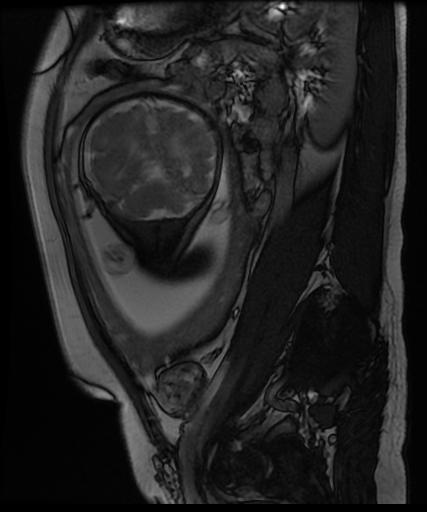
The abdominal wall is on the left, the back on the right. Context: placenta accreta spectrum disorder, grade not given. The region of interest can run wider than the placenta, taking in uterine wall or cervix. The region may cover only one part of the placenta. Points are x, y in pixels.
MRI of the pelvis in pregnancy, sagittal plane.
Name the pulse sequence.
Balanced turbo field echo.
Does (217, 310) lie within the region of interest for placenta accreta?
Yes, it is inside.
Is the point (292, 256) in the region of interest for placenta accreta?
No, it lies outside the region.